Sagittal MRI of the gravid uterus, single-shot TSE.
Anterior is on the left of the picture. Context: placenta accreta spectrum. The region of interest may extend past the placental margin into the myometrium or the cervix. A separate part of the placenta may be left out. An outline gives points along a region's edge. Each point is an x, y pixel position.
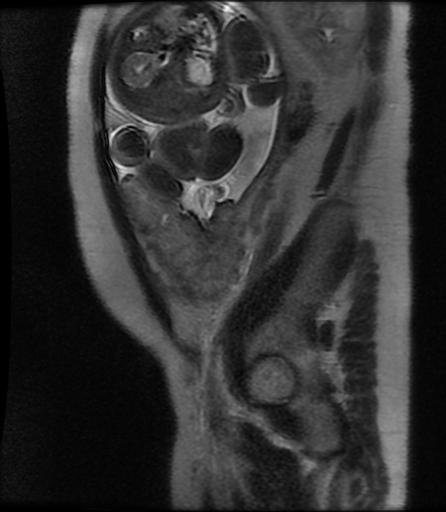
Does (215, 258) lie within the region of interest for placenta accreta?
Yes, it lies within the region.
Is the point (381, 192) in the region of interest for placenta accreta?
No, it is outside.
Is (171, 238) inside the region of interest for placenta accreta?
Yes, it is inside.
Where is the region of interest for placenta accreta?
Region of interest for placenta accreta: outline 121,178 131,178 205,227 221,207 238,204 247,194 256,193 252,248 246,268 233,285 218,297 195,298 161,279 124,210.